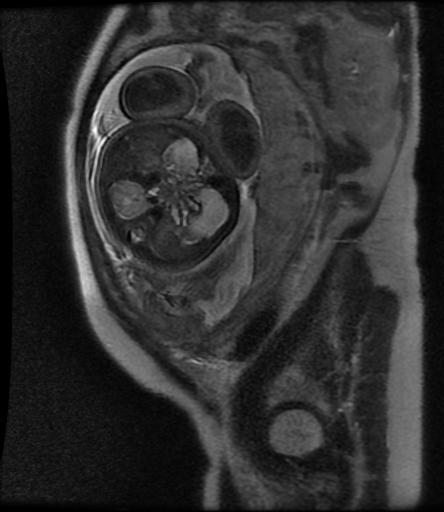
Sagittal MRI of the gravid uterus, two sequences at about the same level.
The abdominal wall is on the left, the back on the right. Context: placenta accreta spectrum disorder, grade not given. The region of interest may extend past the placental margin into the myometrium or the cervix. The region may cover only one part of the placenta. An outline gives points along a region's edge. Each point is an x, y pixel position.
Image 1, single-shot fast spin echo: region of interest for placenta accreta, outline (234, 43) (246, 44) (278, 64) (300, 87) (322, 148) (322, 187) (305, 231) (266, 304) (243, 319) (236, 340) (217, 354) (186, 346) (207, 340) (220, 330) (254, 289) (266, 147) (253, 86) (238, 63) (231, 47).
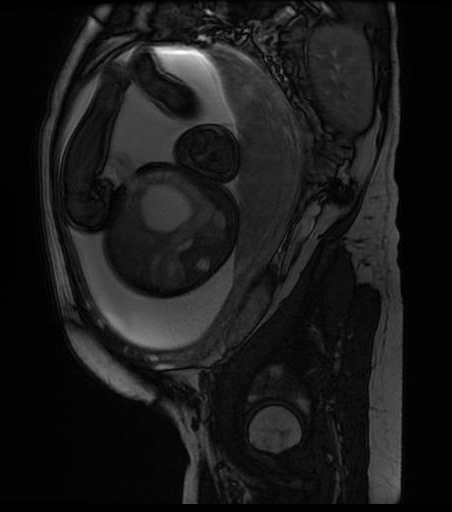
Image 2, balanced steady-state free precession: region of interest, outline (217, 42) (251, 47) (301, 121) (296, 212) (223, 337) (198, 365) (158, 368) (147, 360) (148, 354) (174, 353) (197, 342) (214, 323) (234, 283) (243, 157) (238, 124) (210, 55).